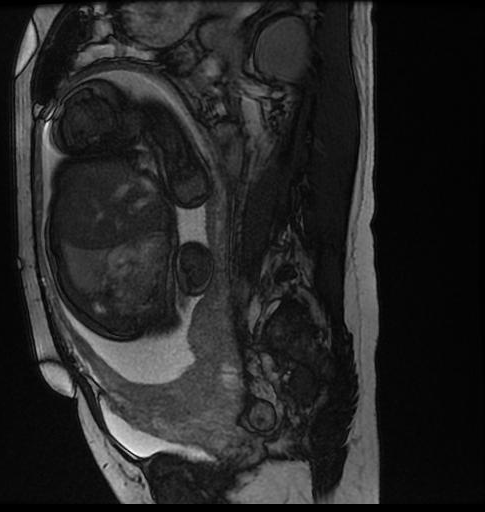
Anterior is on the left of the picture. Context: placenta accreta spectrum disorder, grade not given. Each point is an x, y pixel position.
Sagittal MRI of the gravid uterus, balanced steady-state free precession.
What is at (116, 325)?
Fetal trunk.
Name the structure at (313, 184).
Paraspinal muscle.
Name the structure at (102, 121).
Fetal limb.
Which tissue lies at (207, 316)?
Placenta.
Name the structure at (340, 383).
Gluteal muscle.